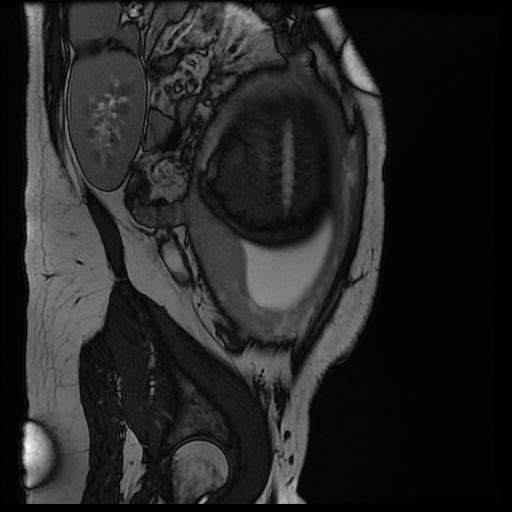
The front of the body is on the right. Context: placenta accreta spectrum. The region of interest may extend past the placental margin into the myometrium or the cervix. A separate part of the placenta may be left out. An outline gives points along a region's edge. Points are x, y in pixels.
Sagittal MRI of the gravid uterus, balanced steady-state free precession, slices from one side toward the other.
Image 1: placental region of interest, outline (190, 195) (187, 211) (193, 240) (211, 282) (242, 329) (251, 336) (284, 337) (297, 328) (299, 324) (290, 312) (259, 306) (249, 286) (240, 244) (217, 228).
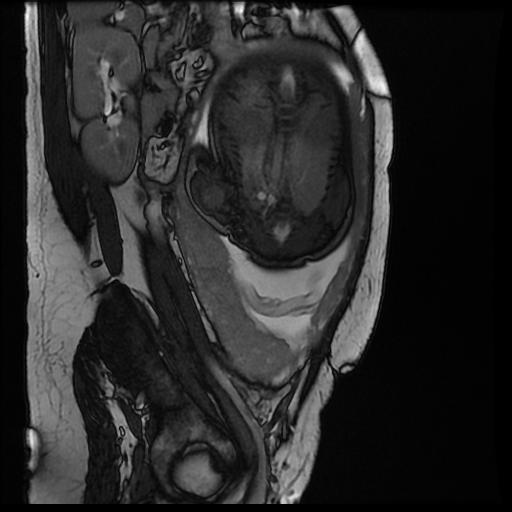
Image 2: region of interest, outline (177, 181) (172, 203) (177, 235) (221, 344) (239, 368) (254, 382) (283, 385) (307, 360) (332, 302) (349, 274) (366, 203) (356, 231) (313, 319) (310, 340) (297, 353) (287, 350) (277, 339) (253, 327) (233, 294) (224, 268) (222, 245) (197, 217) (187, 194).
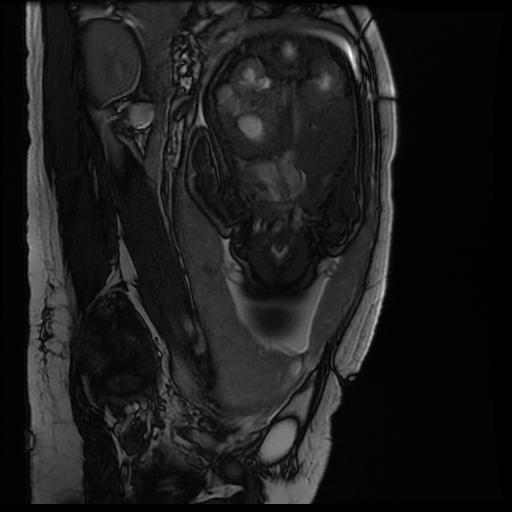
Image 3: region of interest, outline (178, 170) (174, 230) (214, 387) (226, 403) (267, 418) (311, 375) (356, 303) (368, 252) (368, 219) (361, 212) (318, 307) (305, 355) (287, 359) (266, 352) (245, 336) (227, 292) (215, 239) (186, 193).
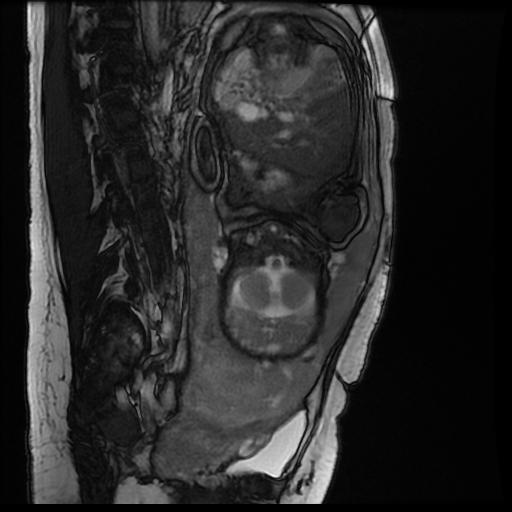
Image 4: region of interest, outline (369, 164) (367, 223) (338, 269) (321, 336) (307, 359) (271, 363) (245, 359) (225, 339) (211, 202) (186, 180) (194, 337) (190, 372) (162, 431) (166, 465) (211, 468) (246, 454) (304, 403) (361, 296) (380, 234) (378, 181).
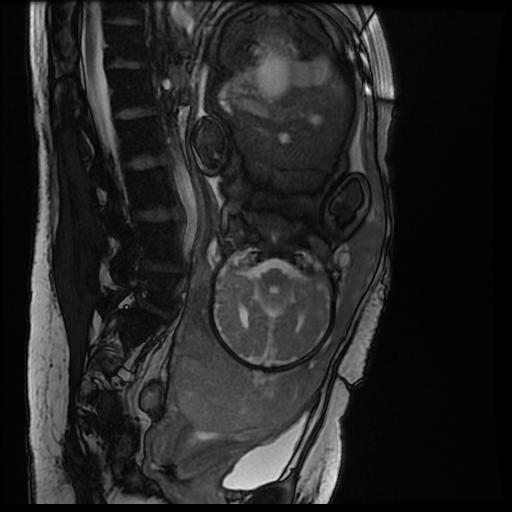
Image 5: region of interest, outline (363, 226) (350, 242) (344, 303) (334, 331) (293, 373) (261, 377) (242, 371) (218, 352) (207, 330) (207, 274) (198, 252) (193, 285) (183, 303) (168, 360) (168, 388) (150, 437) (154, 455) (180, 473) (201, 470) (254, 443) (266, 443) (286, 429) (332, 362) (375, 266) (379, 245) (375, 228).
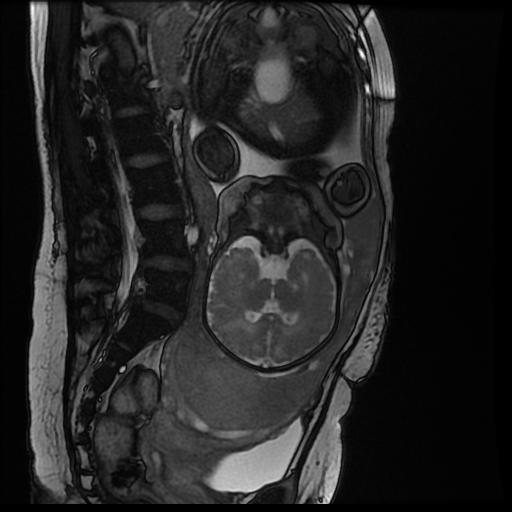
Image 6: region of interest, outline (374, 195) (350, 222) (350, 277) (331, 340) (311, 362) (276, 375) (233, 365) (213, 345) (200, 310) (199, 245) (196, 305) (165, 346) (161, 400) (150, 428) (153, 472) (166, 482) (206, 476) (228, 450) (276, 436) (315, 396) (357, 322) (383, 255) (382, 199).
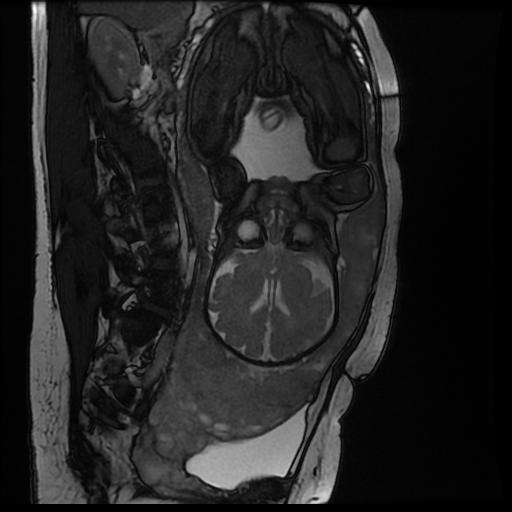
Image 7: region of interest, outline (377, 192) (356, 206) (340, 243) (337, 328) (292, 369) (247, 374) (218, 348) (207, 334) (200, 272) (158, 399) (166, 438) (196, 452) (208, 436) (260, 433) (312, 400) (327, 362) (354, 333) (370, 295) (382, 220).
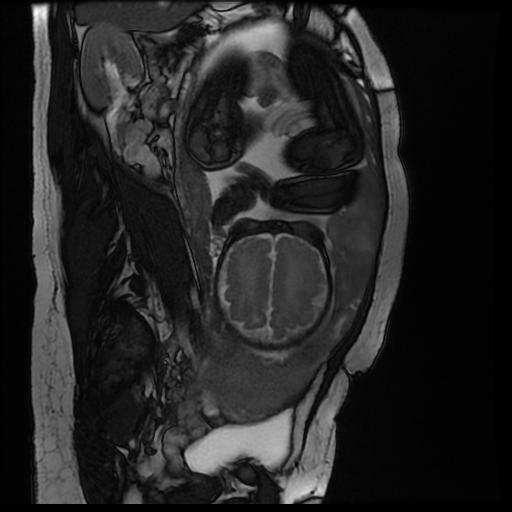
Image 8: region of interest, outline (183, 154) (181, 179) (207, 317) (205, 384) (230, 415) (240, 422) (253, 422) (297, 398) (358, 312) (374, 248) (385, 227) (386, 197) (375, 173) (363, 165) (358, 192) (334, 217) (331, 227) (338, 305) (325, 330) (291, 357) (274, 360) (237, 340) (216, 309) (206, 259) (210, 186).
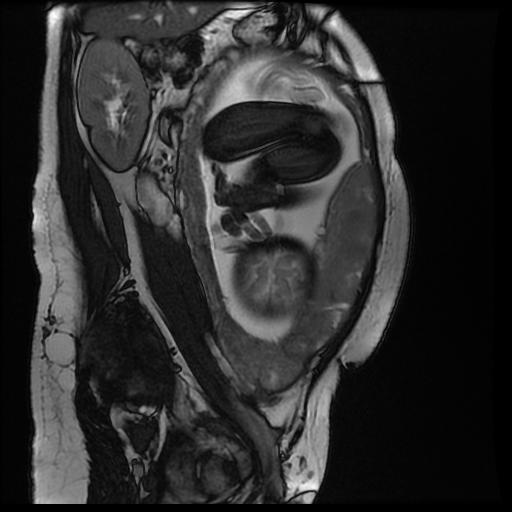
Image 9: region of interest, outline (187, 121) (178, 150) (178, 199) (184, 233) (218, 332) (230, 361) (245, 379) (260, 388) (283, 389) (353, 300) (373, 240) (369, 178) (360, 162) (343, 182) (329, 208) (311, 288) (290, 323) (290, 333) (261, 345) (228, 318) (213, 281) (201, 219) (204, 195) (194, 176) (194, 146).
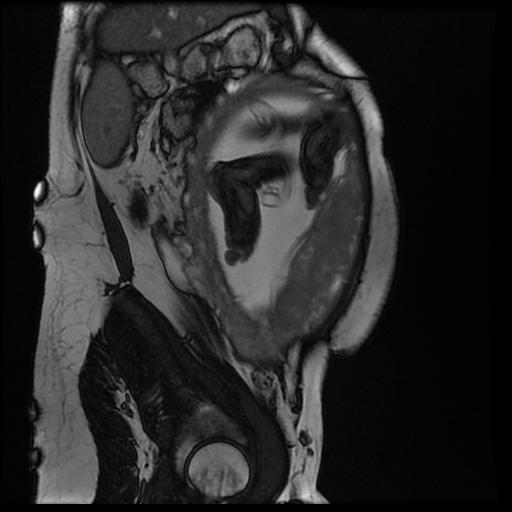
Image 10: region of interest, outline (196, 152) (183, 180) (192, 277) (244, 358) (284, 358) (288, 347) (306, 337) (333, 300) (349, 265) (359, 203) (355, 155) (292, 259) (288, 281) (274, 308) (260, 321) (247, 318) (215, 257) (204, 219) (204, 179).